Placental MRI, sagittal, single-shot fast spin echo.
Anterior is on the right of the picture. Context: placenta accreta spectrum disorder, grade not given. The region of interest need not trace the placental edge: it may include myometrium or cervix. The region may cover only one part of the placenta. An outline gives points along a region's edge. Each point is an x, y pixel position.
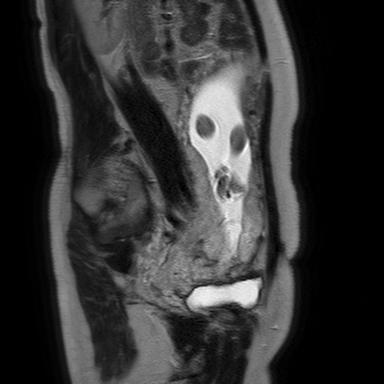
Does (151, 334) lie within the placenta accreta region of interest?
No, it is outside.
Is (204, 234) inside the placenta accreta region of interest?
Yes, it lies within the region.
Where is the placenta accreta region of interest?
Placenta accreta region of interest: outline 185,143 178,143 178,146 184,158 194,212 159,268 157,280 165,294 181,297 202,285 221,285 259,275 266,268 267,253 263,179 257,158 252,164 251,186 245,202 239,256 233,259 226,252 223,215 213,196 201,156 198,150.